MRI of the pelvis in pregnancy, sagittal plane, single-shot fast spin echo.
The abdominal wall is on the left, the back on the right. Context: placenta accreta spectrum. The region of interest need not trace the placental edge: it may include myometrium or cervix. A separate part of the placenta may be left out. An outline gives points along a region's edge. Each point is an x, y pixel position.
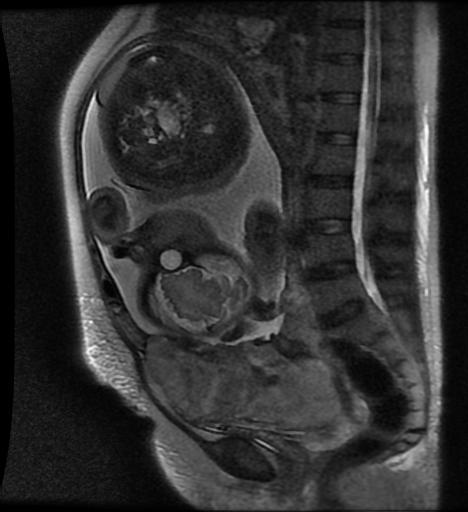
Placenta accreta region of interest: outline (293, 258) (337, 373) (358, 398) (360, 415) (345, 445) (308, 447) (279, 433) (200, 425) (175, 412) (151, 380) (148, 338) (214, 346) (274, 338) (285, 317).
The region spans about 35% of the picture's height. It takes up about 8% of the picture's area.